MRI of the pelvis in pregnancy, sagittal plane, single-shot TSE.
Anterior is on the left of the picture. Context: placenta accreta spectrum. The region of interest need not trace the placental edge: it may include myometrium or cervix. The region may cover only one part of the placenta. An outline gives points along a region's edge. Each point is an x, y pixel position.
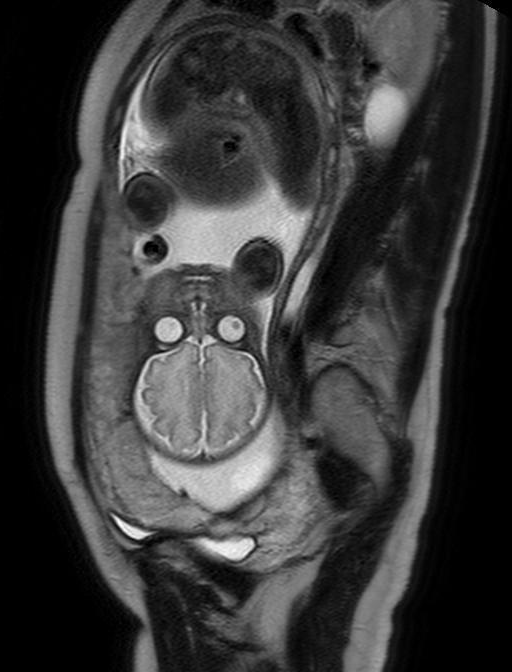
{"region of interest for placenta accreta": "outline 113,170 123,243 134,282 126,373 119,399 135,450 172,497 215,513 284,470 259,527 238,538 185,535 139,525 116,508 97,467 85,422 85,341 106,175"}
The region is at most about 15% as thick as it is long. It fills about 5% of the picture.